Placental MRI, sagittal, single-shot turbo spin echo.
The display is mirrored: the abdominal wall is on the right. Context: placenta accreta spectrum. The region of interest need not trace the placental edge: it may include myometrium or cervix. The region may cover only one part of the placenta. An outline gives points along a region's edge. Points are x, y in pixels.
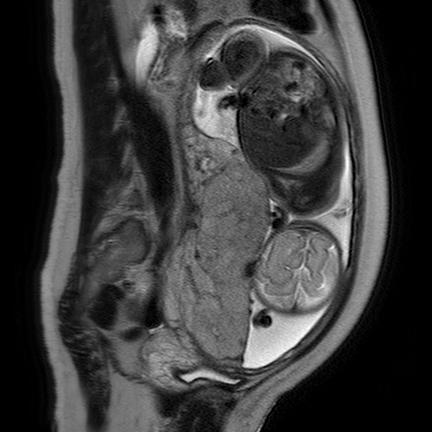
The region of interest for placenta accreta fills about 9% of the picture.
Position of the region of interest for placenta accreta: outline 182,126 188,211 162,282 163,316 202,363 241,372 245,264 262,236 268,192 237,149.